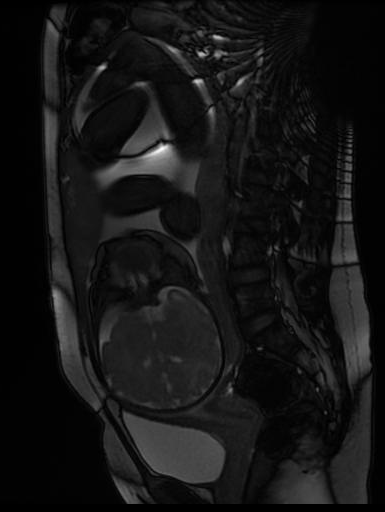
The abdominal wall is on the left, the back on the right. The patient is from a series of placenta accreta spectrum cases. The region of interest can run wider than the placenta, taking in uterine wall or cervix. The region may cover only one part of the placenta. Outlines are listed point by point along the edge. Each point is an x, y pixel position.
Sagittal MRI of a pregnant patient, balanced steady-state free precession.
Region of interest for placenta accreta: outline 70,149 95,186 102,220 84,280 87,311 81,306 66,249 59,167.
The region fills about 2% of the picture. At its thickest the region measures about 25% of its long extent.